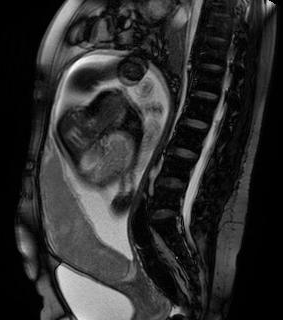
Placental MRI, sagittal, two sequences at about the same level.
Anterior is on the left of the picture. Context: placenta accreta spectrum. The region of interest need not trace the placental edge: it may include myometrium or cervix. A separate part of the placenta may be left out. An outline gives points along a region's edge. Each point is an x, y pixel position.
Image 1, balanced turbo field echo: placental region of interest, outline 49,137 63,181 99,244 133,264 137,260 168,299 170,310 166,315 151,317 125,293 65,263 49,248 36,188 42,146.
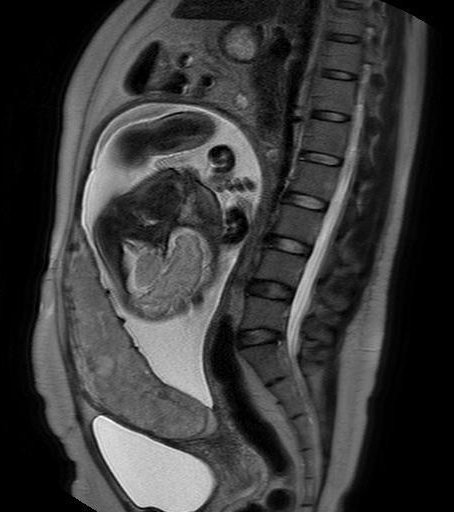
Image 2, single-shot TSE: region of interest, outline 76,222 89,248 102,295 147,370 175,392 207,408 221,408 265,467 263,489 236,500 201,458 108,415 85,399 72,369 63,306 69,243.